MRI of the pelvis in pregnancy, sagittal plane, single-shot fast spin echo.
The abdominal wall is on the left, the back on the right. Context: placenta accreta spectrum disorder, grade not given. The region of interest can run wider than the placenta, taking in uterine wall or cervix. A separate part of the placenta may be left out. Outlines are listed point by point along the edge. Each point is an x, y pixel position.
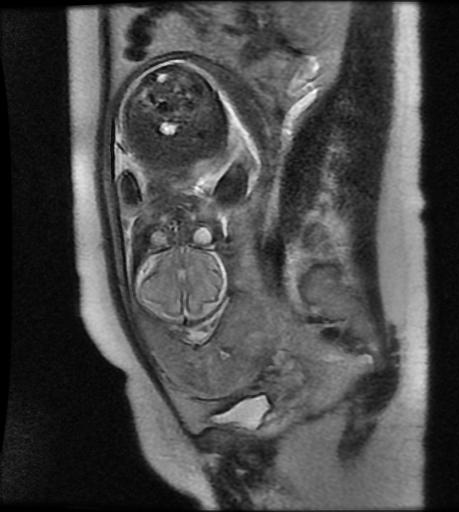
Measurements: The placenta accreta region of interest is at most about 25% as thick as it is long.
Position of the placenta accreta region of interest: outline (267, 179) (259, 244) (277, 322) (269, 359) (253, 382) (226, 396) (190, 394) (164, 378) (142, 343) (135, 313) (178, 343) (200, 347) (214, 336) (236, 288) (230, 224).